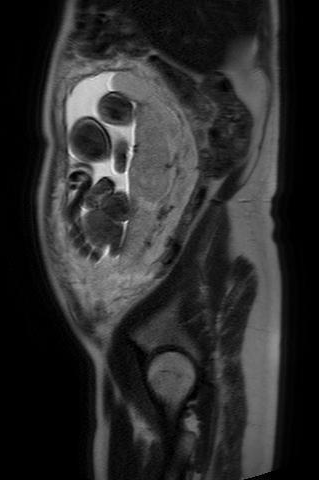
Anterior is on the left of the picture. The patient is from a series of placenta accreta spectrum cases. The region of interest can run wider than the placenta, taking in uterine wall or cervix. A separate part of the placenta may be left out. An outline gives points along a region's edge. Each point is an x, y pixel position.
Placental MRI, sagittal, single-shot fast spin echo.
The region of interest for placenta accreta spans about 50% of the picture's height.
Position of the region of interest for placenta accreta: outline (138, 61) (165, 85) (186, 120) (197, 175) (167, 267) (137, 301) (121, 296) (120, 268) (135, 213) (131, 173) (140, 103) (110, 78).